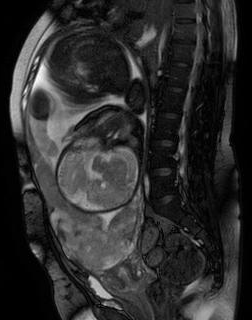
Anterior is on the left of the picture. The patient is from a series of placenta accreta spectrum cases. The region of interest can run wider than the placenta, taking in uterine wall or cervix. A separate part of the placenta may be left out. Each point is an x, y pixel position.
Placental MRI, sagittal, balanced steady-state free precession.
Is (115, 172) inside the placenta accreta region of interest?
No, it lies outside the region.
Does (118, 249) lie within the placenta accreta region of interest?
Yes, it lies within the region.
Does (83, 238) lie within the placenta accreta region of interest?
Yes, it lies within the region.